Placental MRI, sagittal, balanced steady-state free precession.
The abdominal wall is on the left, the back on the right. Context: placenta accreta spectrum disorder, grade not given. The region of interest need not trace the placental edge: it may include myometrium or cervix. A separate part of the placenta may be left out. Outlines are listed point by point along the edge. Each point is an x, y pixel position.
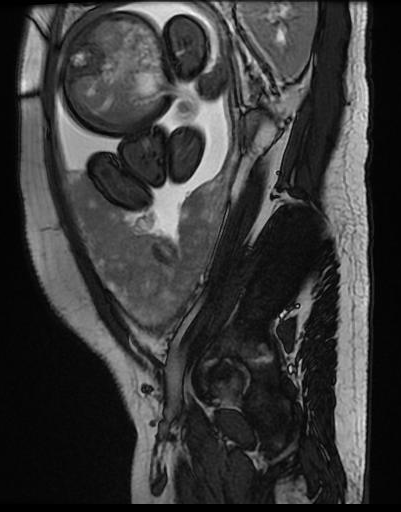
Position of the region of interest for placenta accreta: outline 229,168 218,233 188,301 160,325 138,321 99,278 67,199 72,180 85,170 134,232 163,238 182,257 181,203.
The region takes up about 6% of the picture's area. From top to bottom the region covers roughly 30% of the picture.